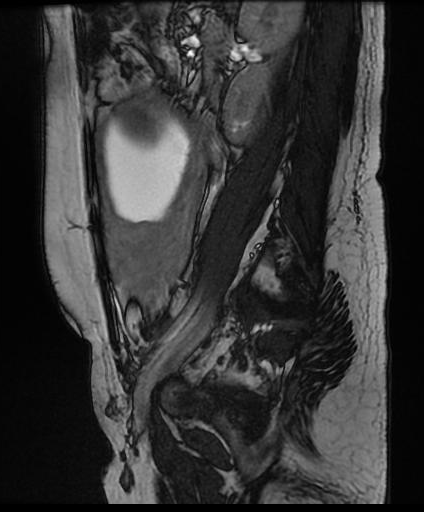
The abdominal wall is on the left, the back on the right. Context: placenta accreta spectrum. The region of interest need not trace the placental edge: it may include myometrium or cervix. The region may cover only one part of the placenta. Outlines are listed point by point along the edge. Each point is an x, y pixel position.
Sagittal MRI of the gravid uterus, BTFE (balanced gradient echo).
Position of the placental region of interest: outline (108, 209) (134, 225) (180, 214) (192, 222) (189, 261) (168, 301) (147, 306) (111, 281) (100, 234).
- The region spans about 20% of the picture's height.
- At its thickest the region measures about 70% of its long extent.